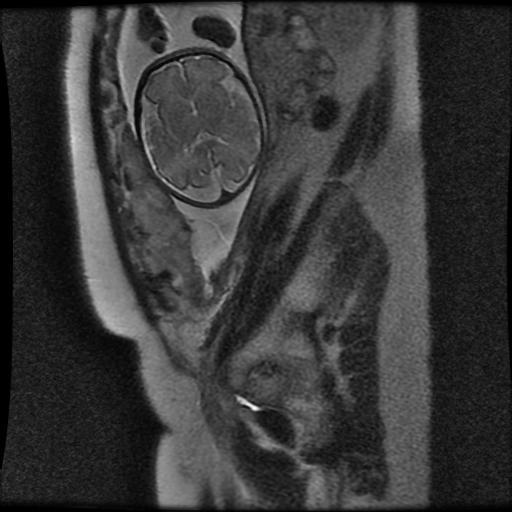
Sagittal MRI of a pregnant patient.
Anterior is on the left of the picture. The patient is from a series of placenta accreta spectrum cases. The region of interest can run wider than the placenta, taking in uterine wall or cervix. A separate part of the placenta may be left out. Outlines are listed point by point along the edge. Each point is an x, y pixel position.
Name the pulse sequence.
Single-shot TSE.
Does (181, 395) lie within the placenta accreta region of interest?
No, it lies outside the region.
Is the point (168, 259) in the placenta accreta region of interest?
Yes, it lies within the region.
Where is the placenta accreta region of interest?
Placenta accreta region of interest: outline 124,120 141,162 189,232 200,280 199,313 153,312 140,287 121,227 111,163.